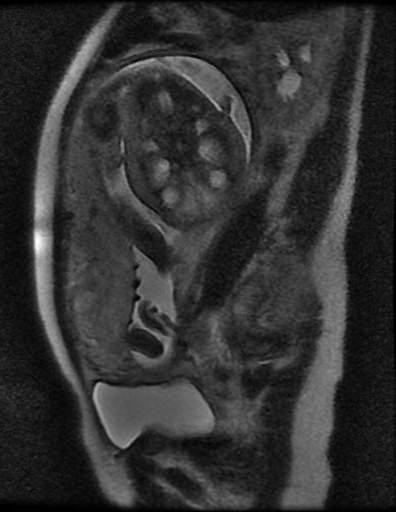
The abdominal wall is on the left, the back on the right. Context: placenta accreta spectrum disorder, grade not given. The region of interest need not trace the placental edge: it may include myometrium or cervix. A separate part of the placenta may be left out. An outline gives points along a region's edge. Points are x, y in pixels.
Sagittal MRI of the gravid uterus, single-shot turbo spin echo.
Placenta accreta region of interest: outline 85,96 90,144 106,193 122,223 133,268 133,304 127,320 132,360 148,367 168,367 183,375 146,380 101,377 75,341 62,274 65,180 71,131.
The region fills about 7% of the picture.